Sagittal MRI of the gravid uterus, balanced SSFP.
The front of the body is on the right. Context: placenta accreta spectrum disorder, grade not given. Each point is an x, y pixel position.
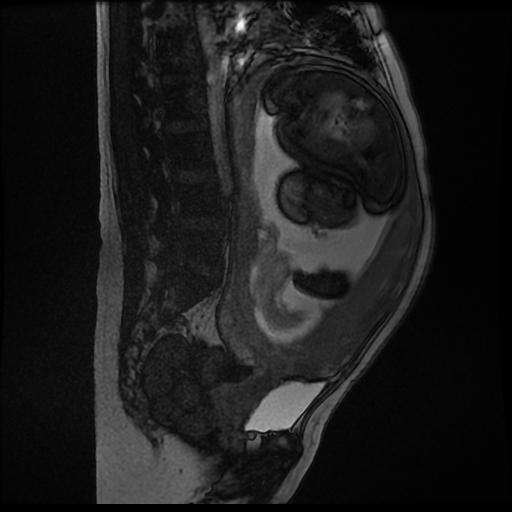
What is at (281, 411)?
Maternal bladder.
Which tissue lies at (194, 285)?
Maternal vertebral body.
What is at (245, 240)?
Placenta.
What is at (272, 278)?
Umbilical cord.
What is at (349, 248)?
Amniotic fluid.